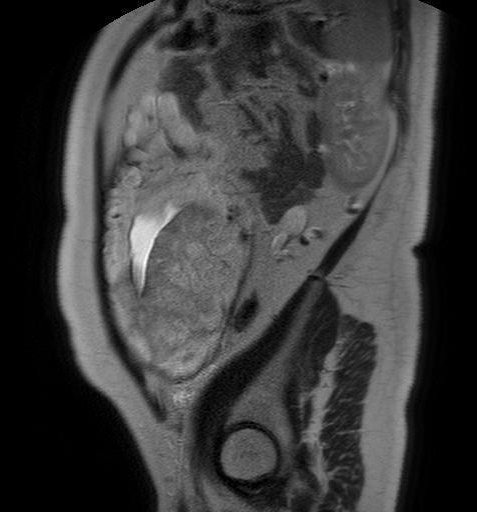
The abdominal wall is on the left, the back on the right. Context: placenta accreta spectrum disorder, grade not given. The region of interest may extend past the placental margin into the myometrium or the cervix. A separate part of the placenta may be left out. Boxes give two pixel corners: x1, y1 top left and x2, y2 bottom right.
Sagittal MRI of a pregnant patient, single-shot turbo spin echo.
Position of the placenta accreta region of interest: box x1=108 y1=200 x2=250 y2=379.
- The region spans about 35% of the picture's height.